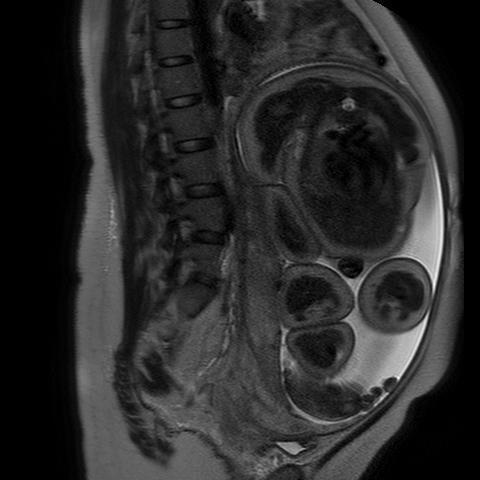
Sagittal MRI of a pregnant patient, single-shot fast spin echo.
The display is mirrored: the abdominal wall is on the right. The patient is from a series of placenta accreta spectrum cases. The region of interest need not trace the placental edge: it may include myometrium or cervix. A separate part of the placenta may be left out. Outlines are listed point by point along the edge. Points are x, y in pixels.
The placenta accreta region of interest fills about 5% of the picture.
Position of the placenta accreta region of interest: outline 235,173 243,288 239,338 217,369 215,410 225,438 260,446 270,436 310,434 288,409 279,383 273,317 277,260 261,239 249,183.